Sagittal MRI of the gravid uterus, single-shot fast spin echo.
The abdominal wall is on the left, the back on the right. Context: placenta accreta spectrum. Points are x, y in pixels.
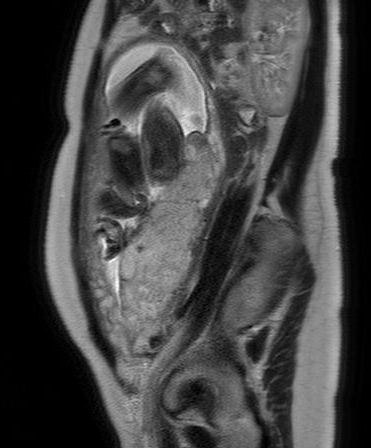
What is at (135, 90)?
Fetal limb.
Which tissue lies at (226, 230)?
Iliopsoas muscle.
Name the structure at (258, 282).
Hip bone.
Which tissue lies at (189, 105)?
Amniotic fluid.
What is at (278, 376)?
Gluteal muscle.